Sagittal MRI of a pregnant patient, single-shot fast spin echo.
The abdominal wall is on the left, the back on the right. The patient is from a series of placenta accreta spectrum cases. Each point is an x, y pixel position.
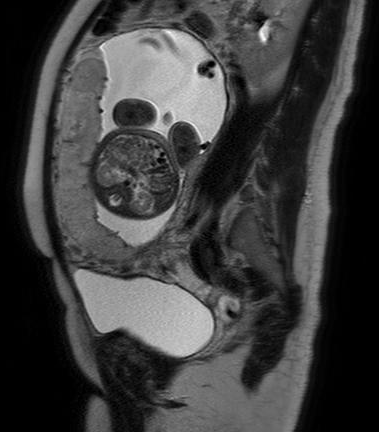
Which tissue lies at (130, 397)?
Pubic bone.
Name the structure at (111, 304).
Maternal bladder.
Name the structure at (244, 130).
Iliopsoas muscle.
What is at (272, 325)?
Gluteal muscle.
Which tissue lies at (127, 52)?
Amniotic fluid.